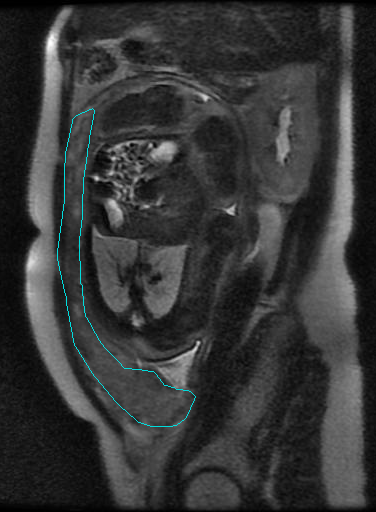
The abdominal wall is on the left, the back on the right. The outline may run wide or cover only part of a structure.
Sagittal MRI of the gravid uterus, single-shot turbo spin echo (ssh-TSE), with an outline drawn in.
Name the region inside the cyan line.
The placental region of interest. At its thickest the region measures about 15% of its long extent. It fills about 4% of the picture.